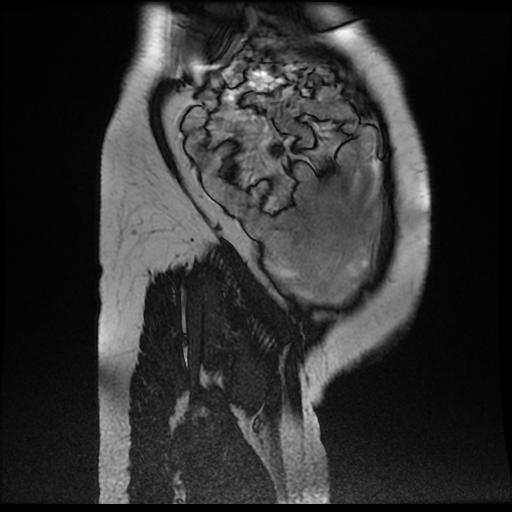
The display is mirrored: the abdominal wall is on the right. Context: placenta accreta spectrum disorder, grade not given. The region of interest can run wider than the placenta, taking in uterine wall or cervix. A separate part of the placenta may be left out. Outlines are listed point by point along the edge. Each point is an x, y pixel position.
Sagittal MRI of the gravid uterus, balanced SSFP.
- The region of interest for placenta accreta is at most about 80% as thick as it is long.
- It takes up about 4% of the picture's area.
Position of the region of interest for placenta accreta: outline 343,172 305,176 297,200 266,219 263,269 276,288 303,301 335,305 362,286 375,254 375,213 356,205.